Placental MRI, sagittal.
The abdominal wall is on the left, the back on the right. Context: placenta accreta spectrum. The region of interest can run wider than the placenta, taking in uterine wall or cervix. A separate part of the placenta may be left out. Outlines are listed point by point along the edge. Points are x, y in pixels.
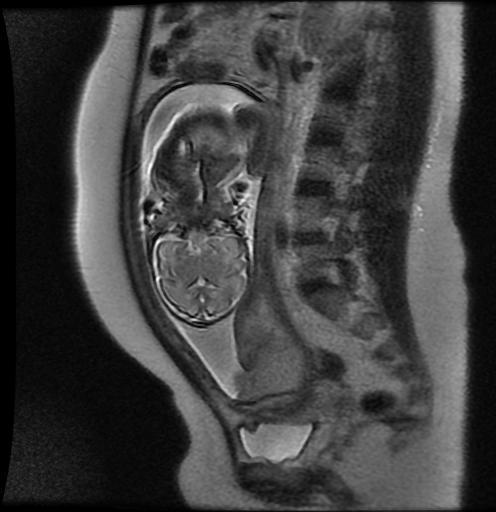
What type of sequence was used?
Single-shot fast spin echo.
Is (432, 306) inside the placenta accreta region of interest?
No, it lies outside the region.
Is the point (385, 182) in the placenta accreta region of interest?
No, it is outside.
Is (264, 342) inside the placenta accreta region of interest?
Yes.
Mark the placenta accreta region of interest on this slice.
Placenta accreta region of interest: outline 264,244 311,383 291,416 254,418 234,407 251,372 240,361 236,319 258,280 254,253.